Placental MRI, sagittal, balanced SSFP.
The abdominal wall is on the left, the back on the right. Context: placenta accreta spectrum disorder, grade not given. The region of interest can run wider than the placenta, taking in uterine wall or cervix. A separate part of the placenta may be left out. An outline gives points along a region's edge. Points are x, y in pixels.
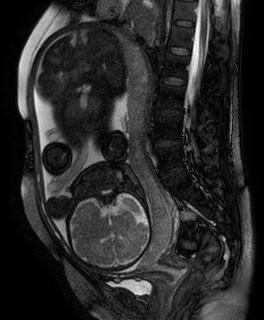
Position of the placenta accreta region of interest: outline 117,28 139,42 150,59 155,75 156,93 146,151 158,178 179,210 175,249 187,261 187,274 183,281 179,287 170,289 139,277 134,272 151,244 153,224 147,193 130,160 127,130 128,69.
From top to bottom the region covers roughly 80% of the picture. It is at most about 15% as thick as it is long.